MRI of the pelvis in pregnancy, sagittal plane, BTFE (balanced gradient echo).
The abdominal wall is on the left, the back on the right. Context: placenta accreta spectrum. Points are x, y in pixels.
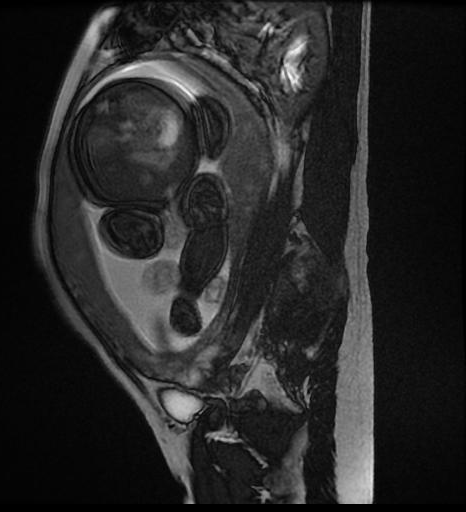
Paraspinal muscle: (346, 35) and (335, 143).
Fetal limb: (201, 193).
Umbilical cord: (158, 277).
Subcutaneous fat: (355, 431).
Gluteal muscle: (318, 467).